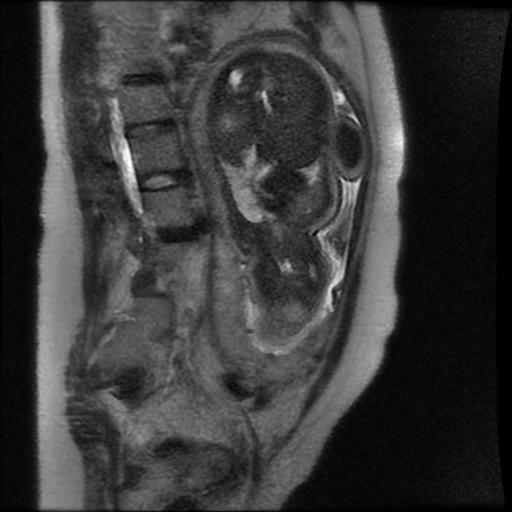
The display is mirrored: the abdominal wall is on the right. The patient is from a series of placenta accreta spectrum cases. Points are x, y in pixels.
Sagittal MRI of the gravid uterus, single-shot fast spin echo.
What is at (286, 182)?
Fetal limb.
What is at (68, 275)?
Subcutaneous fat.
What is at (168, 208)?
Maternal vertebral body.
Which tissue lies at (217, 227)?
Myometrium.
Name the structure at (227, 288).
Placenta.